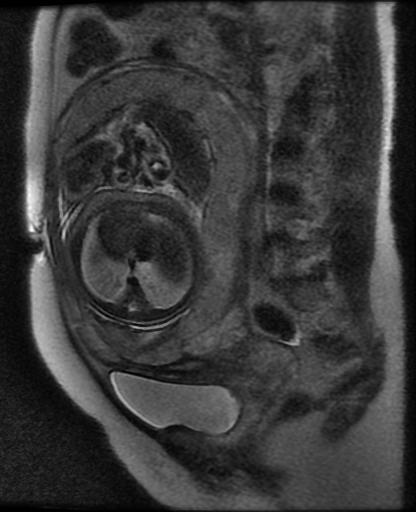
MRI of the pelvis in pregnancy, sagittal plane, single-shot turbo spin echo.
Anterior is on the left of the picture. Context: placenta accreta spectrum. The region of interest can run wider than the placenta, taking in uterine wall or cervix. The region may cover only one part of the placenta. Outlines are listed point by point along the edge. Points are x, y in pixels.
At its thickest the placental region of interest measures about 20% of its long extent. It takes up about 12% of the picture's area.
Position of the placental region of interest: outline 137,59 173,63 214,79 260,139 240,238 241,302 244,328 252,336 292,351 292,377 273,391 191,384 121,365 172,332 203,293 204,220 218,169 198,117 155,95 108,118 57,164 52,140 69,99 89,79.